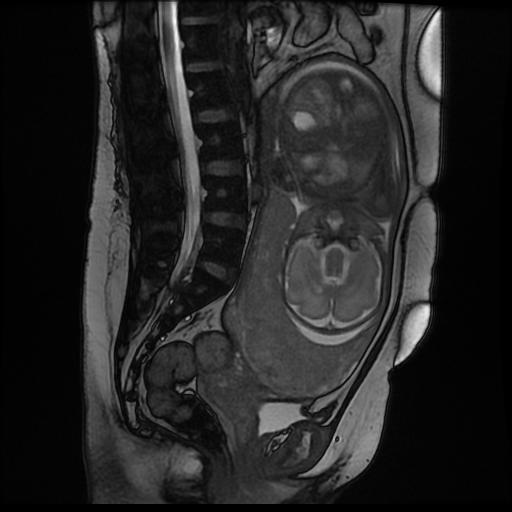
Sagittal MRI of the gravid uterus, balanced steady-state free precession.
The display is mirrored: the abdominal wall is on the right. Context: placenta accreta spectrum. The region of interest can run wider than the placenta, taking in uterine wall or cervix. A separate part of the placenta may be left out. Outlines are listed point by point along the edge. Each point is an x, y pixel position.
From top to bottom the region of interest for placenta accreta covers roughly 45% of the picture. It takes up about 6% of the picture's area.
Region of interest for placenta accreta: outline (272, 189) (261, 189) (237, 285) (222, 312) (237, 349) (233, 366) (199, 374) (208, 404) (226, 418) (256, 399) (299, 400) (336, 389) (354, 373) (379, 329) (380, 320) (329, 347) (304, 338) (294, 326) (277, 290) (277, 270) (296, 213).